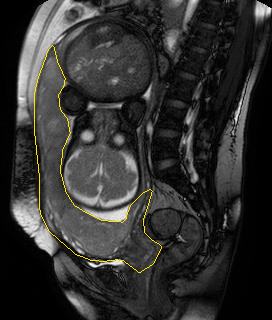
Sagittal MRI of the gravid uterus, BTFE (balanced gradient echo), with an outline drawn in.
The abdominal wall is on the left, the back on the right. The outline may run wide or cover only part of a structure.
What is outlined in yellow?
The placenta accreta region of interest. From top to bottom the region covers roughly 70% of the picture.